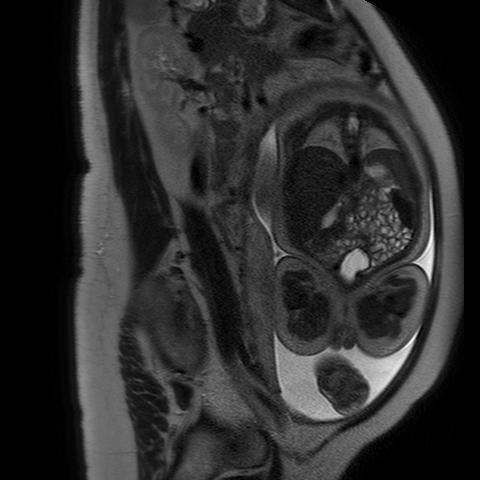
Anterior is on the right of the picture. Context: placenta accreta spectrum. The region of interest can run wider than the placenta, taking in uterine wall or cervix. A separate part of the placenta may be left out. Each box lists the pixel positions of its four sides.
Sagittal MRI of the gravid uterus, single-shot turbo spin echo.
Position of the placental region of interest: box left=245, top=210, right=273, bottom=394.
From top to bottom the region covers roughly 40% of the picture.